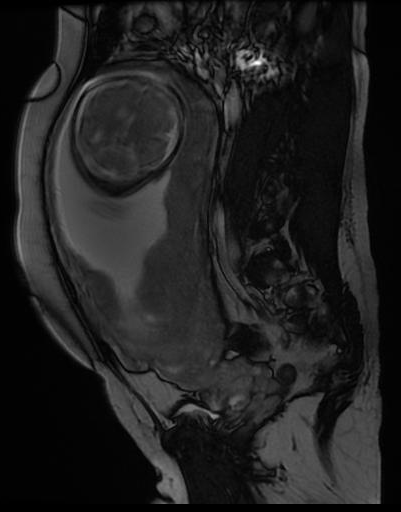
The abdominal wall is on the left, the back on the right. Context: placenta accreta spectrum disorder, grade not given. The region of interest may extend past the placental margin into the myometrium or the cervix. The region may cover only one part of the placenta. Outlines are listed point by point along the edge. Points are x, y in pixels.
Sagittal MRI of a pregnant patient, balanced turbo field echo.
The placenta accreta region of interest spans about 60% of the picture's height.
Placenta accreta region of interest: outline 179,78 204,89 217,107 206,235 227,337 212,377 198,387 122,365 82,306 58,240 107,277 127,316 142,327 154,325 140,290 151,249 168,225 167,192 187,140.